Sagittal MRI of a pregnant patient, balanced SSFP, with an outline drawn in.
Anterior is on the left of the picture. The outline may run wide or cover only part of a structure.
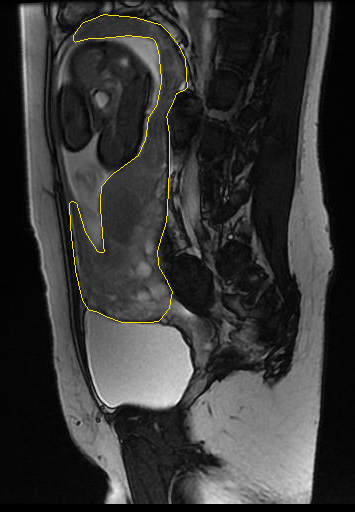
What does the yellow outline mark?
The placental region of interest. It spans about 60% of the picture's height. It takes up about 8% of the picture's area.